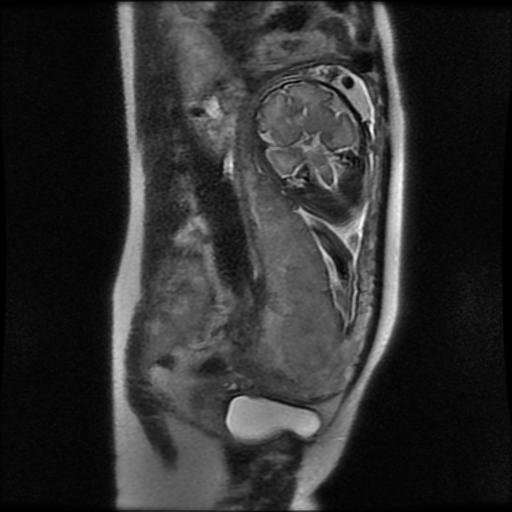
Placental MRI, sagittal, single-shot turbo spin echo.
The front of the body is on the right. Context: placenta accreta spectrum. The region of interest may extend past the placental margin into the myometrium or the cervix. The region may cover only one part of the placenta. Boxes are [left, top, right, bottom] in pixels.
Position of the placenta accreta region of interest: box [231, 173, 352, 402].
The region is at most about 45% as thick as it is long. It takes up about 6% of the picture's area.